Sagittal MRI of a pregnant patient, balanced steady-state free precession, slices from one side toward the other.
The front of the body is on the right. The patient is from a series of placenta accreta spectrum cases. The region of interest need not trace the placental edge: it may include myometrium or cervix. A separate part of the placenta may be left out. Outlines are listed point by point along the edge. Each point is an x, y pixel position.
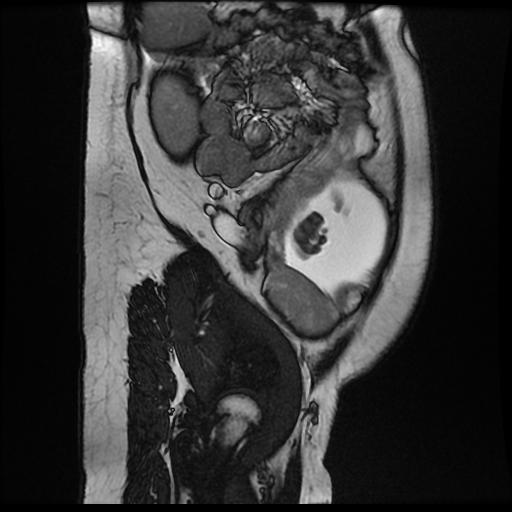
Image 1: placental region of interest, outline 282,229 270,236 267,297 302,337 323,333 337,320 335,307 308,280 287,267 282,253.
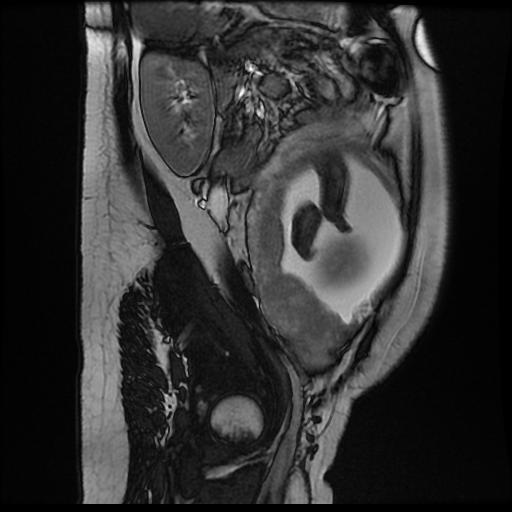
Image 2: region of interest, outline 286,140 256,181 245,230 258,297 270,322 303,365 316,370 337,354 358,328 341,320 293,276 279,271 281,206 288,176 305,150.
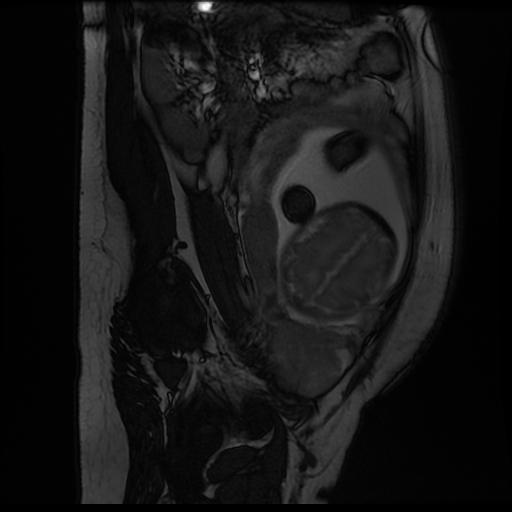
Image 3: region of interest, outline 318,106 296,106 257,120 239,156 236,175 241,240 256,289 253,330 259,351 272,381 293,394 316,398 349,368 387,295 366,310 357,327 298,322 278,300 270,192 276,172 304,131 335,125 341,115.
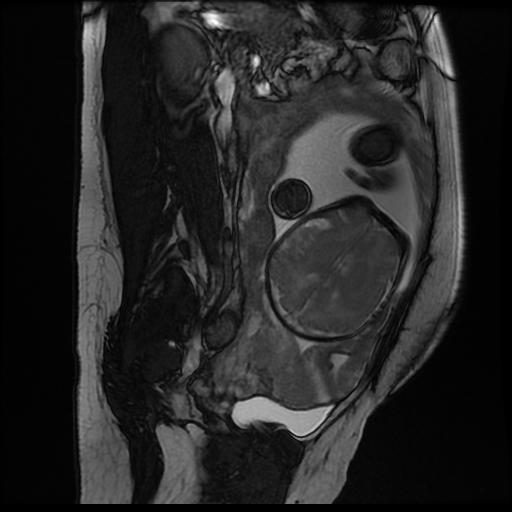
Image 4: region of interest, outline 310,105 279,107 251,131 236,200 244,310 216,364 227,398 262,392 287,405 325,402 359,375 371,336 388,310 352,335 305,341 272,315 260,280 275,223 266,198 281,167 286,136 306,117.
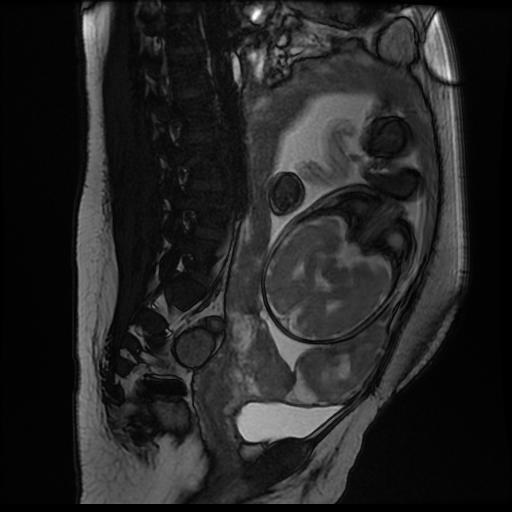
Image 5: region of interest, outline 302,65 286,70 261,89 246,122 246,205 228,274 223,345 194,373 194,400 206,417 227,420 241,405 255,401 301,406 346,402 363,383 388,332 388,321 381,318 333,349 306,352 292,371 274,349 258,315 270,173 281,134 292,117 306,110 312,86.
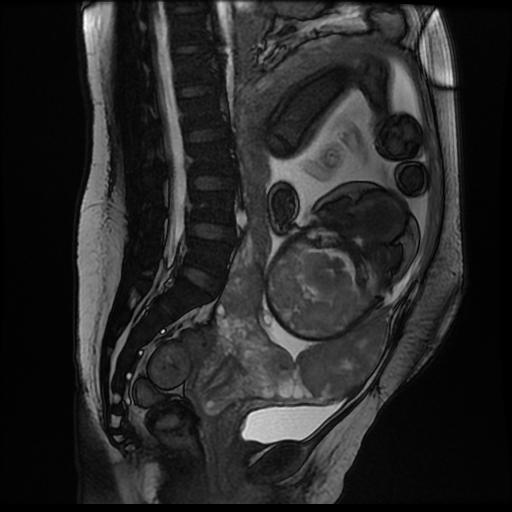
Image 6: region of interest, outline 274,68 242,95 238,135 248,228 215,308 215,332 191,384 200,407 217,420 241,421 259,409 301,403 316,406 338,400 378,362 388,334 391,309 346,335 306,349 291,361 270,341 258,318 269,246 263,212 266,122 282,88.
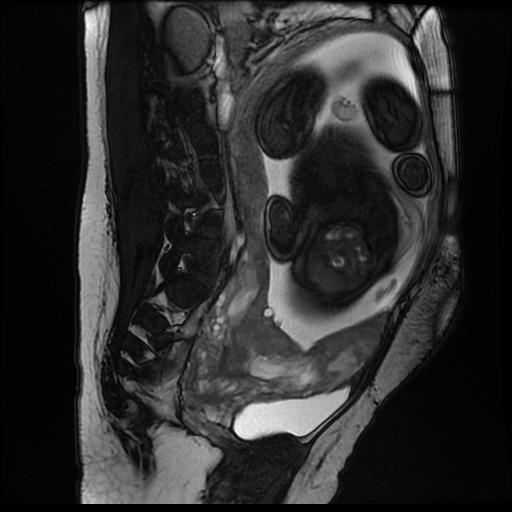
Image 7: region of interest, outline 277,62 259,67 251,77 239,94 229,127 240,211 240,251 197,333 182,378 179,405 198,424 230,426 235,412 252,400 273,402 336,389 362,367 378,339 386,312 333,333 306,353 271,318 265,299 268,258 260,231 266,181 255,124 259,99 286,66.
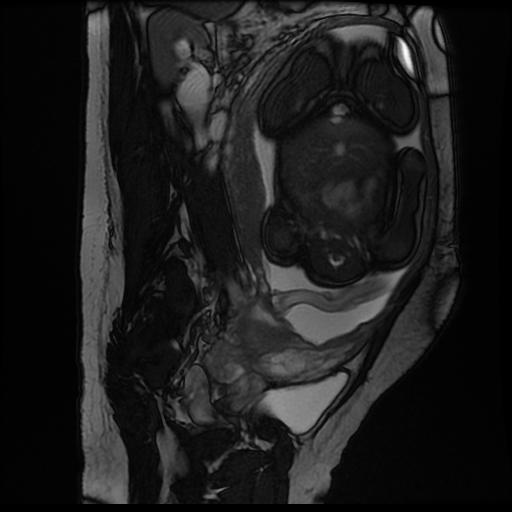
Image 8: region of interest, outline 269,61 250,76 236,96 220,161 229,212 250,281 250,294 224,341 235,362 251,371 263,386 309,383 333,374 359,350 374,322 325,345 310,345 281,326 270,311 257,245 262,177 253,156 253,116 263,88 277,71 277,62.
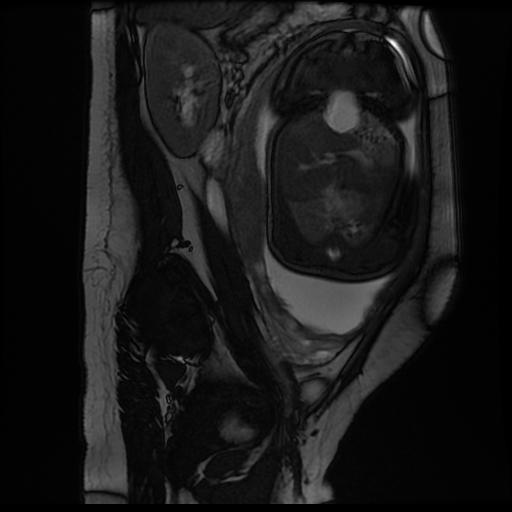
Image 9: region of interest, outline 250,105 235,132 224,180 228,223 256,304 276,347 289,361 312,367 339,352 350,338 320,339 296,326 274,299 262,252 262,190 255,164 256,111.
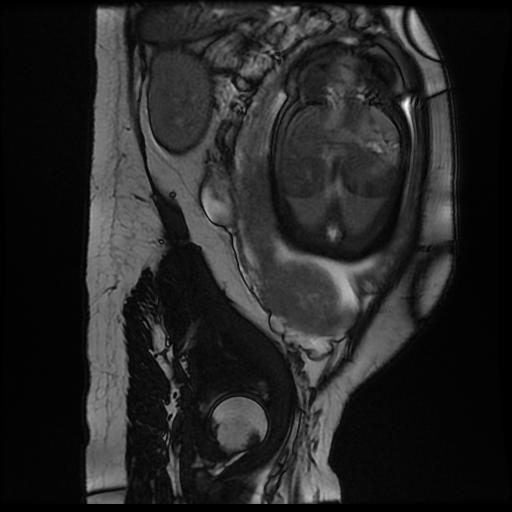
Image 10: region of interest, outline 283,70 260,88 241,122 231,179 214,168 200,189 211,217 231,229 236,258 268,326 311,355 340,336 349,313 339,307 317,261 287,265 273,255 265,144.